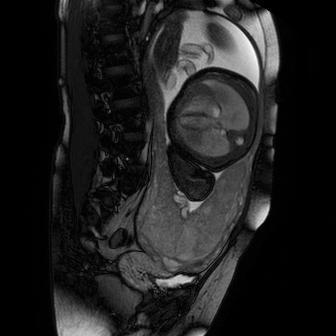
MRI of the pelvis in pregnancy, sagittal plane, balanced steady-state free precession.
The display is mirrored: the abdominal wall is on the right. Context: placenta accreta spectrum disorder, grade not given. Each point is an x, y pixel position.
Position of the fetal limb: (172, 26).
Position of the subcutaneous fat: (257, 27).
Position of the umbilical cord: (191, 51).
Position of the placenta: (205, 230).